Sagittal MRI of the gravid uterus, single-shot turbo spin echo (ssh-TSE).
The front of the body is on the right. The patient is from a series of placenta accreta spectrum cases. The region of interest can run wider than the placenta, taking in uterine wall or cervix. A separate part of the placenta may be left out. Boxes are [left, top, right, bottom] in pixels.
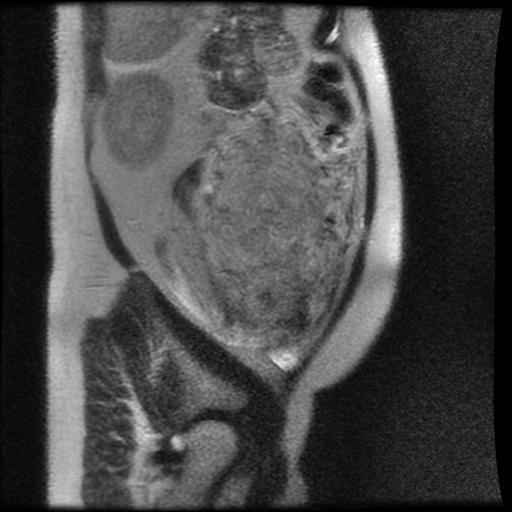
Position of the placental region of interest: box [198, 114, 335, 344].
The region spans about 45% of the picture's height.